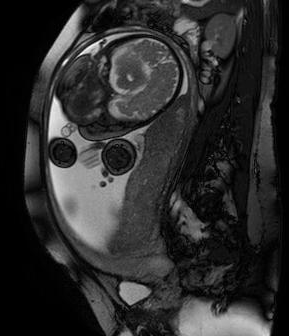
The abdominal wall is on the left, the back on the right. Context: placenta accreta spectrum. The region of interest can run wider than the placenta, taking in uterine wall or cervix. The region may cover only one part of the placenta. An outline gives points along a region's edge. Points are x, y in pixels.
Placental MRI, sagittal, balanced SSFP.
Placenta accreta region of interest: outline (185, 94) (197, 100) (190, 143) (164, 200) (162, 228) (170, 268) (164, 276) (121, 276) (105, 271) (109, 244) (122, 220) (128, 181) (139, 164) (145, 132).
The region spans about 55% of the picture's height.